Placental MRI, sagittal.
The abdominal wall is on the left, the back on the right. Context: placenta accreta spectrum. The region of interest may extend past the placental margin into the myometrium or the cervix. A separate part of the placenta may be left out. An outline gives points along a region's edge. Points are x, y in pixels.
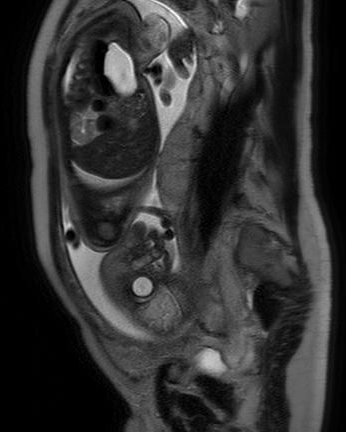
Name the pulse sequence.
Single-shot turbo spin echo.
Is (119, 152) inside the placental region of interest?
No, it lies outside the region.
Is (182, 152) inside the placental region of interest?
Yes.
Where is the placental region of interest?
Placental region of interest: outline (215, 88) (215, 107) (195, 176) (191, 222) (186, 223) (167, 210) (161, 193) (163, 147) (181, 118) (196, 109).